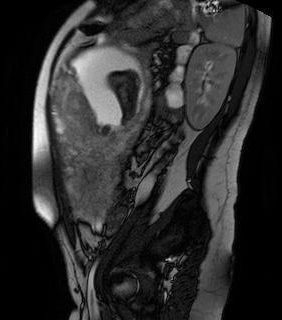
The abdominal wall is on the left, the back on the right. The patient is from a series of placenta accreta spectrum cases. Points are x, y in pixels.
Sagittal MRI of the gravid uterus, balanced SSFP.
Maternal kidney: (210, 51).
Amniotic fluid: (91, 67) and (106, 104).
Placenta: (109, 151).